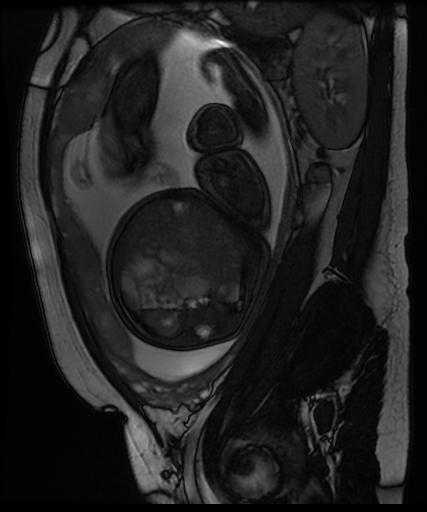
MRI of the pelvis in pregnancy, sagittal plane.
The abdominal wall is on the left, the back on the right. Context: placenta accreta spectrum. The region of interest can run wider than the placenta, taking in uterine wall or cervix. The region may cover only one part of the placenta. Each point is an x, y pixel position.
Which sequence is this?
Balanced steady-state free precession.
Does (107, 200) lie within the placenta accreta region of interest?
No, it is outside.
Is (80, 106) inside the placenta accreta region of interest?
Yes, it lies within the region.